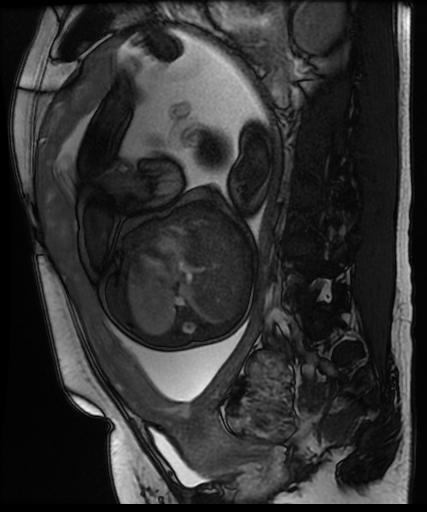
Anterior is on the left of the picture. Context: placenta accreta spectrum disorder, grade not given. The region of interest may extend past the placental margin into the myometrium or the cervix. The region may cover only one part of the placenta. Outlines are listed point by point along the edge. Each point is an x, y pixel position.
Sagittal MRI of a pregnant patient.
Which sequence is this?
Balanced steady-state free precession.
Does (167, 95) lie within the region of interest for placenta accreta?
No.
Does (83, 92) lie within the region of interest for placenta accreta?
Yes, it is inside.
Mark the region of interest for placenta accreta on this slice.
Region of interest for placenta accreta: outline 112,42 110,79 59,143 51,179 67,208 76,260 109,336 163,397 190,402 205,391 244,337 255,313 256,338 218,407 237,448 227,458 209,464 194,466 161,428 135,412 102,372 79,312 44,244 37,218 34,174 49,109 97,46.